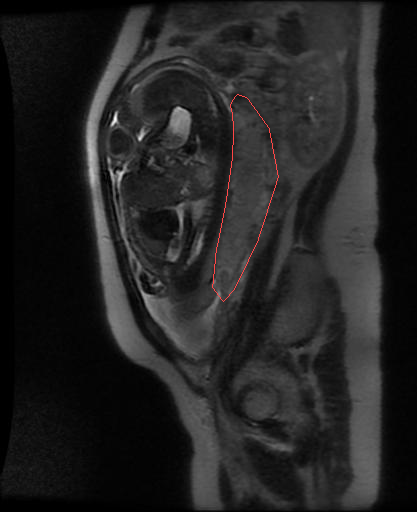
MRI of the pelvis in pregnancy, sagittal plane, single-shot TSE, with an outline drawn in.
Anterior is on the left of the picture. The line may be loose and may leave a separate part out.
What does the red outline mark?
The placenta accreta region of interest. It is at most about 20% as thick as it is long. From top to bottom the region covers roughly 40% of the picture.